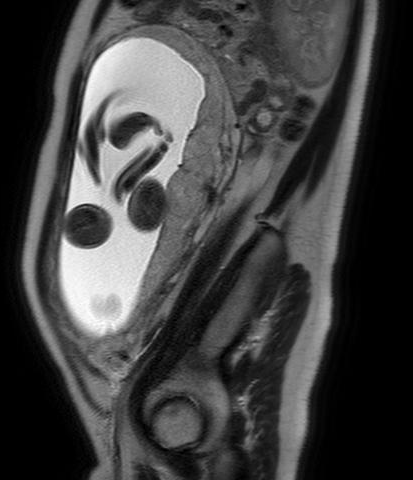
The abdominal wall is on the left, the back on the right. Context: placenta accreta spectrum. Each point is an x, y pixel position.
Sagittal MRI of a pregnant patient, single-shot turbo spin echo (ssh-TSE).
Position of the maternal bowel: (272, 50).
Position of the amniotic fluid: (108, 68), (155, 82), (83, 190) and (89, 277).
Position of the placenta: (214, 118).
Position of the gluteal muscle: (293, 279) and (266, 372).
Position of the hip bone: (214, 446).